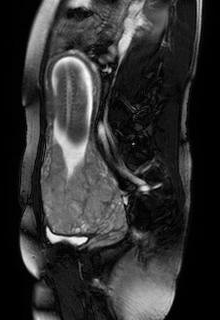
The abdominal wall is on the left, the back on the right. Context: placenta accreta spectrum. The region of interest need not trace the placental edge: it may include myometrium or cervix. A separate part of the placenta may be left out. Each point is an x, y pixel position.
Sagittal MRI of a pregnant patient, BTFE (balanced gradient echo).
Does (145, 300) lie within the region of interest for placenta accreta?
No, it lies outside the region.
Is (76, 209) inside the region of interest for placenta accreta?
Yes.